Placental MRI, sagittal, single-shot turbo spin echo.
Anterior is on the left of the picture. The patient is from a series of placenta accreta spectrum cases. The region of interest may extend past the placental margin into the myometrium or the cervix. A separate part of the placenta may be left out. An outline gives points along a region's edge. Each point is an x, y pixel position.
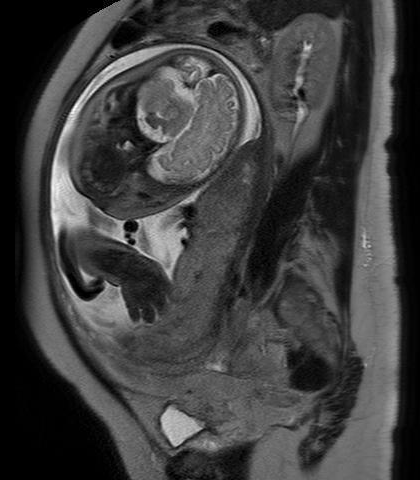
The region of interest for placenta accreta spans about 50% of the picture's height.
Region of interest for placenta accreta: outline 263,139 271,139 272,156 266,193 212,355 201,367 178,371 143,365 117,346 114,336 147,332 172,307 178,262 189,247 204,193 242,144.